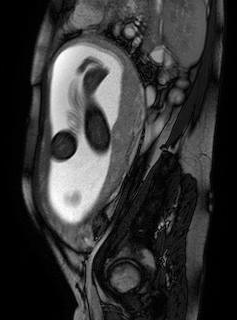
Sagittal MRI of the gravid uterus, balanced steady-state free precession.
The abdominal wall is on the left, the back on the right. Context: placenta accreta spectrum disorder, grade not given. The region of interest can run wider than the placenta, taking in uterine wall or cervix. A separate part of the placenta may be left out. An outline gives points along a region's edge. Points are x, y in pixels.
Placenta accreta region of interest: outline 89,31 114,41 130,56 145,98 145,125 134,155 117,192 109,203 99,209 98,201 113,160 111,131 117,120 121,101 122,69 121,57 105,46 81,40 63,46 64,42 78,33.
The region takes up about 5% of the picture's area.